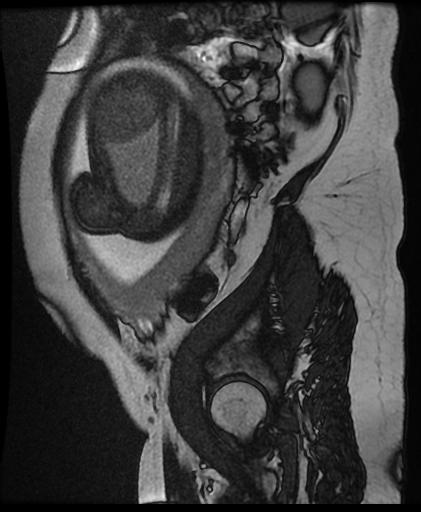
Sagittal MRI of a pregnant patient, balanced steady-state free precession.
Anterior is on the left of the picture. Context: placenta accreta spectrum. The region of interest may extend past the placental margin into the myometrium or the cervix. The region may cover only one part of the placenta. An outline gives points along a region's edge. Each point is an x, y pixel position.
Region of interest for placenta accreta: outline 191,84 203,88 228,120 228,149 234,159 228,196 203,253 163,305 127,316 115,312 96,294 80,262 73,238 75,224 107,275 127,287 138,285 162,264 194,212 202,176 202,119.
- The region fills about 4% of the picture.
- It spans about 45% of the picture's height.